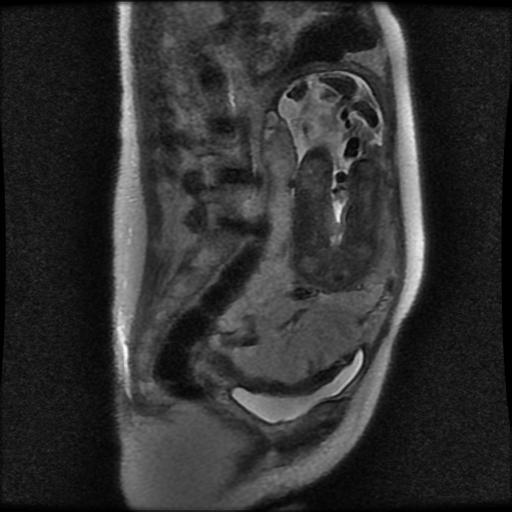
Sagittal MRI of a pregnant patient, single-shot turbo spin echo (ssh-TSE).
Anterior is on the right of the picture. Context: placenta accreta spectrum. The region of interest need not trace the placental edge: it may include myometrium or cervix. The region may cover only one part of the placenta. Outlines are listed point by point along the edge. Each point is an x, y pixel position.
Measurements: The placenta accreta region of interest spans about 55% of the picture's height. It takes up about 8% of the picture's area.
Placenta accreta region of interest: outline 271,115 262,157 273,194 267,240 248,291 200,348 204,372 262,396 311,392 336,377 380,319 399,277 401,253 387,150 387,220 375,271 337,298 298,285 290,273 294,145 285,124.